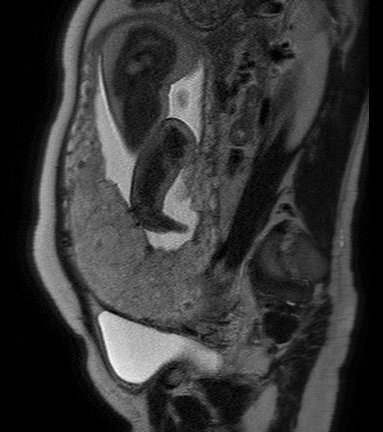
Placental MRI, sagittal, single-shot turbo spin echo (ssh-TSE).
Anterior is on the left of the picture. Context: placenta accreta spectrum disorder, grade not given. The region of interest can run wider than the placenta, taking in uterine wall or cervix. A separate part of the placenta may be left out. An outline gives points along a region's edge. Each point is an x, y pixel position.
Measurements: From top to bottom the region of interest for placenta accreta covers roughly 45% of the picture.
Region of interest for placenta accreta: outline (93, 134) (105, 181) (154, 251) (170, 258) (192, 245) (203, 210) (216, 219) (219, 238) (205, 274) (206, 308) (192, 325) (146, 323) (112, 311) (83, 286) (62, 243) (65, 183).